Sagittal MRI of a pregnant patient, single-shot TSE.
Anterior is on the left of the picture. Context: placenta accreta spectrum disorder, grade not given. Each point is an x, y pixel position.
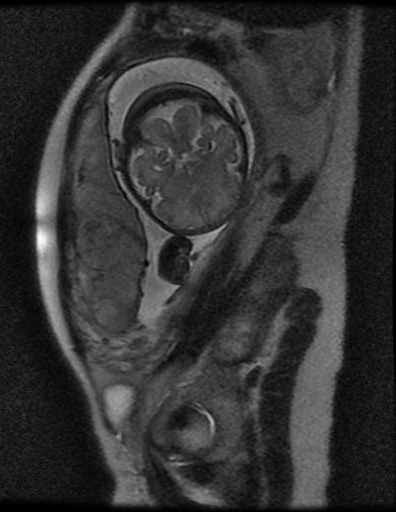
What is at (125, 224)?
Placenta.
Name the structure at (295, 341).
Hip bone.
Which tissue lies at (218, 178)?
Fetal brain.